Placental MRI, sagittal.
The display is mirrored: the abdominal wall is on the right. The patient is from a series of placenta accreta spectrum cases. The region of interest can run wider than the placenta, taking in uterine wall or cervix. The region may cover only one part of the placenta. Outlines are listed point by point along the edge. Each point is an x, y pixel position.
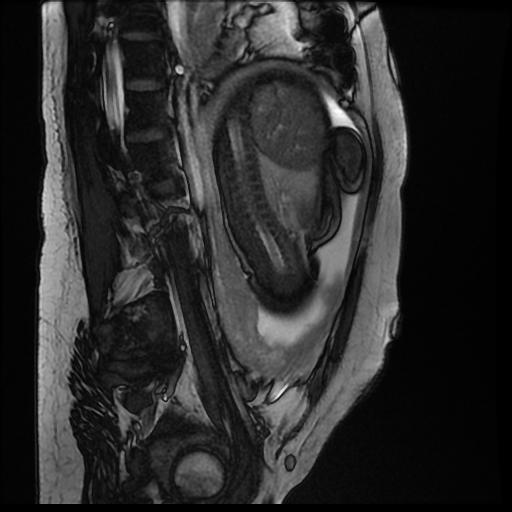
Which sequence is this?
Balanced turbo field echo.
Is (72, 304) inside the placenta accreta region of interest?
No, it lies outside the region.
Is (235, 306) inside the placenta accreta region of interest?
Yes, it lies within the region.
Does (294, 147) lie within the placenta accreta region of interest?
No, it lies outside the region.
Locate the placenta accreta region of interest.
Placenta accreta region of interest: outline (196, 127) (206, 183) (215, 305) (227, 344) (240, 364) (267, 378) (303, 378) (318, 359) (329, 323) (341, 304) (339, 271) (337, 283) (325, 291) (326, 317) (313, 327) (303, 345) (288, 350) (280, 345) (269, 351) (256, 329) (256, 306) (241, 282) (222, 230) (207, 135).